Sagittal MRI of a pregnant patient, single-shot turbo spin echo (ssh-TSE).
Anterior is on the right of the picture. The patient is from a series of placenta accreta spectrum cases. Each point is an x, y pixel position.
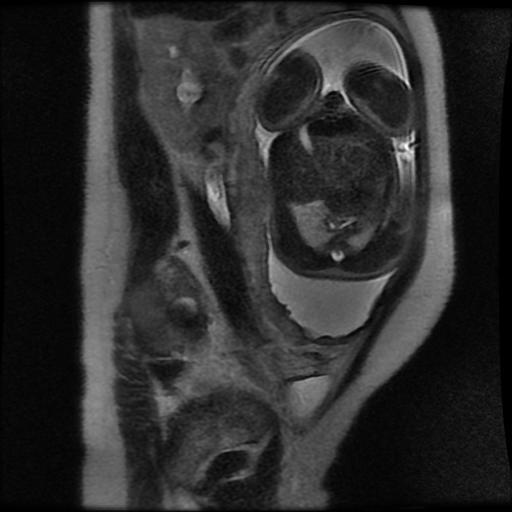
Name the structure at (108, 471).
Subcutaneous fat.
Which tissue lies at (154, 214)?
Paraspinal muscle.
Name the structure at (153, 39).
Maternal kidney.
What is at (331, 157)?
Fetal trunk.